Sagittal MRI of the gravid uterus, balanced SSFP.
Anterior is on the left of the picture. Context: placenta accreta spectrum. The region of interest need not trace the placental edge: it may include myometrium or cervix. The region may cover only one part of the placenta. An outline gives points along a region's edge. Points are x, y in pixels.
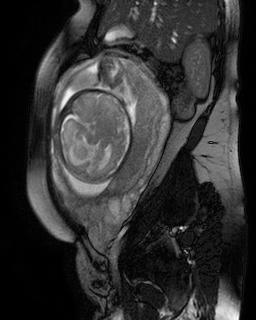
Position of the placenta accreta region of interest: outline 129,53 142,62 160,83 169,103 170,121 160,159 133,209 107,250 102,253 97,251 66,203 75,198 96,199 120,171 133,148 139,99 126,73 124,57.
The region spans about 60% of the picture's height.